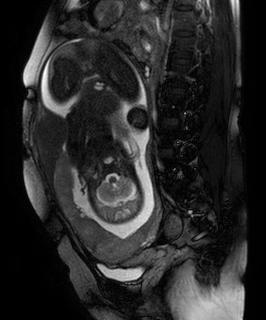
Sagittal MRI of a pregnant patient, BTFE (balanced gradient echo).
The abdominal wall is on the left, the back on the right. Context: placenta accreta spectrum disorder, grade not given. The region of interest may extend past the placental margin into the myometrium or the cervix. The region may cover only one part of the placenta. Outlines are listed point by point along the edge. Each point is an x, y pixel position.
The placental region of interest takes up about 5% of the picture's area.
{"placental region of interest": "outline 57,151 62,152 66,158 71,175 73,202 80,212 100,227 124,239 135,234 157,206 156,231 144,249 167,250 168,254 151,266 112,268 97,260 59,212 53,197 44,169 46,160"}